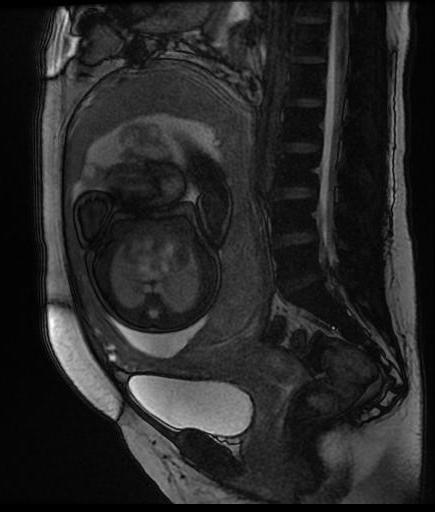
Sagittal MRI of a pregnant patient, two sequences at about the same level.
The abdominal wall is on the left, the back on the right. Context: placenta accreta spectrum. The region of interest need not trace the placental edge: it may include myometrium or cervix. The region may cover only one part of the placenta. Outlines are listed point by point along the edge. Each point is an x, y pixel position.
Image 1, balanced steady-state free precession: placental region of interest, outline 160,59 204,69 244,97 254,111 257,198 273,281 260,335 267,348 289,354 303,369 295,390 271,414 238,383 187,370 177,361 217,303 224,245 234,211 233,180 209,126 195,119 164,115 125,121 92,143 68,189 67,134 82,101 104,77 138,62.
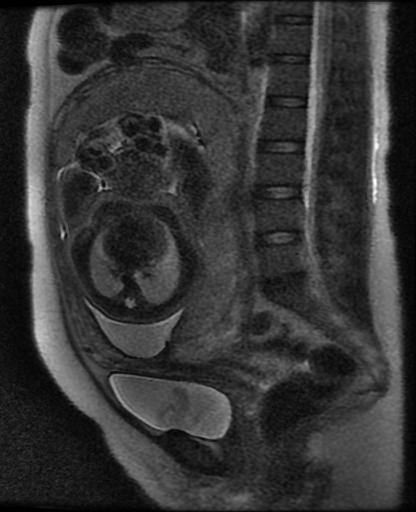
Image 2, single-shot turbo spin echo (ssh-TSE): region of interest, outline 147,59 188,69 217,86 241,113 247,142 239,211 248,245 242,346 291,359 262,396 146,369 172,343 204,277 199,226 210,164 194,124 152,108 119,107 81,138 78,133 72,156 62,164 48,159 57,112 77,87 108,67.